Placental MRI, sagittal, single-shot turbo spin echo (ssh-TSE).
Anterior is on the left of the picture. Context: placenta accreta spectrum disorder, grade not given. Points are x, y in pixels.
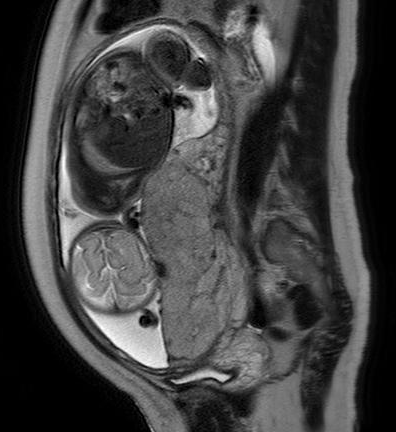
Position of the paraspinal muscle: (314, 43) and (306, 147).
Position of the fetal trunk: (122, 144).
Position of the placenta: (188, 150).
Position of the rectum or sigmoid colon: (307, 311).
Position of the amniotic fluid: (125, 333).